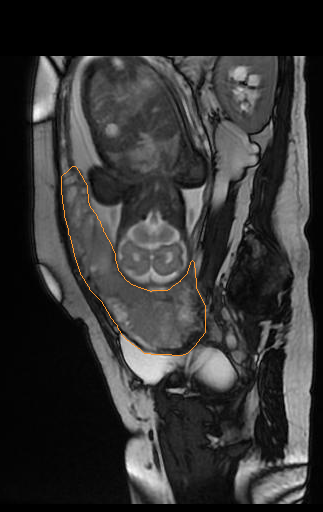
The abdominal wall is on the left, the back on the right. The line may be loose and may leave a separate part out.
Sagittal MRI of the gravid uterus, BTFE (balanced gradient echo), with an outline drawn in.
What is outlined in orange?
The placenta accreta region of interest. From top to bottom the region covers roughly 35% of the picture.